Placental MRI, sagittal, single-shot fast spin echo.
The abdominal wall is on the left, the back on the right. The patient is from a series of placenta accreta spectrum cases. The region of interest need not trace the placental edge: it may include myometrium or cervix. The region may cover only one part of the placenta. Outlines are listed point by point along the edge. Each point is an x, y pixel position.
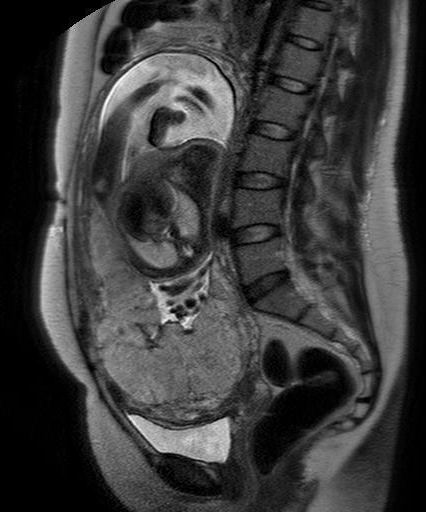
Measurements: The placental region of interest spans about 45% of the picture's height.
Position of the placental region of interest: outline (91, 193) (151, 295) (156, 324) (149, 335) (157, 343) (169, 324) (190, 332) (209, 293) (210, 251) (219, 236) (257, 323) (258, 366) (267, 390) (260, 416) (235, 408) (175, 426) (123, 411) (96, 369) (84, 304).